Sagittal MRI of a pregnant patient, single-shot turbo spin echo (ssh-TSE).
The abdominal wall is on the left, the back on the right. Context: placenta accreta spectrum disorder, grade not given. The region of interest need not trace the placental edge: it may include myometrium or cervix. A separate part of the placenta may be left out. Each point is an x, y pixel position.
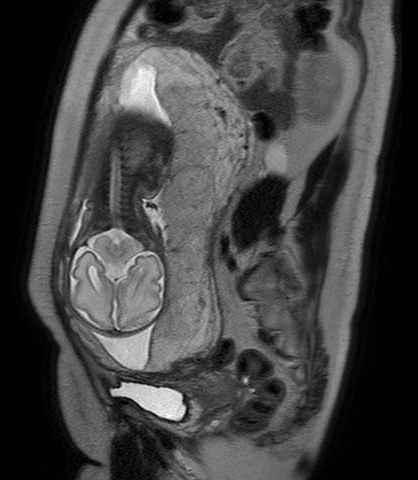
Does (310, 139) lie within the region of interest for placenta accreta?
No, it lies outside the region.
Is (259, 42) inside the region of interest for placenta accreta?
No.
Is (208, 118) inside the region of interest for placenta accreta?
Yes, it lies within the region.